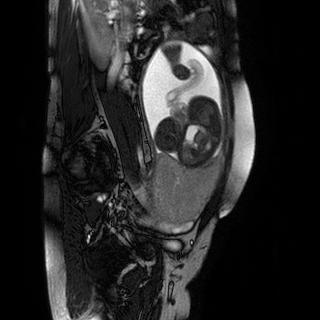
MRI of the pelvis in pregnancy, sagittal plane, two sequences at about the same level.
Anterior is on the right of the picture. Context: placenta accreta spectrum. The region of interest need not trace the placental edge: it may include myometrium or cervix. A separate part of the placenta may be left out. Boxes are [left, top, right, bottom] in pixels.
Image 1, balanced turbo field echo: placental region of interest, box [143, 153, 224, 232].
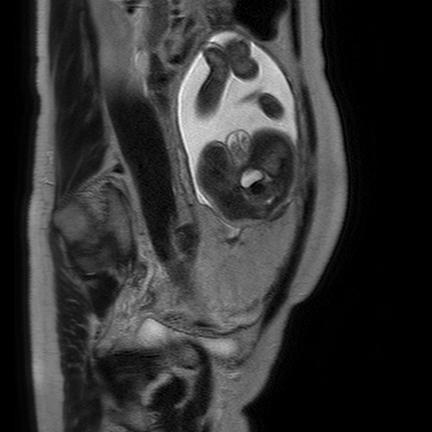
Image 2, single-shot TSE: region of interest, box [189, 202, 295, 314].